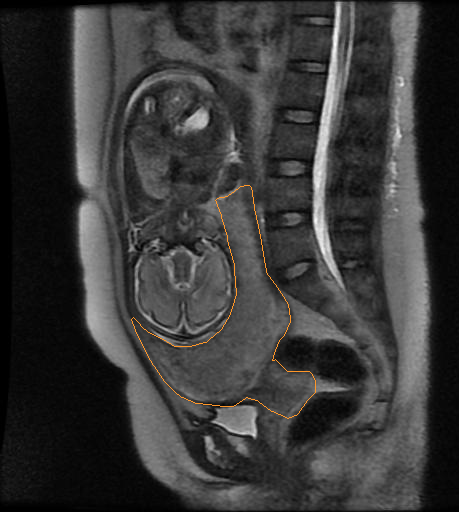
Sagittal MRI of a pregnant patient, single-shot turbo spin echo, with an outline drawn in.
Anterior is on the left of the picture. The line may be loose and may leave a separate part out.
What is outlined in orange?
The placental region of interest. It spans about 45% of the picture's height.